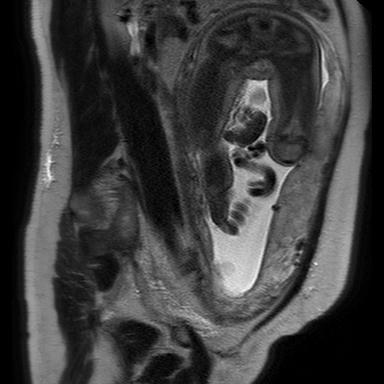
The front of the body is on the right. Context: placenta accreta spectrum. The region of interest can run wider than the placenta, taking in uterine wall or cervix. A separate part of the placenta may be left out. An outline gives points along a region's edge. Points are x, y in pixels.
Sagittal MRI of the gravid uterus, single-shot TSE.
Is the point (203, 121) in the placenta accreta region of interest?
No, it is outside.
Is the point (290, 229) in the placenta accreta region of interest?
Yes, it lies within the region.
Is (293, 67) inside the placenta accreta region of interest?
No.
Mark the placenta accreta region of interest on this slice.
Placenta accreta region of interest: outline 326,38 321,39 326,52 330,82 325,89 324,111 316,146 290,174 283,186 261,272 255,286 247,290 242,297 227,295 234,310 252,314 265,306 285,287 288,278 302,259 346,102 345,84 338,54.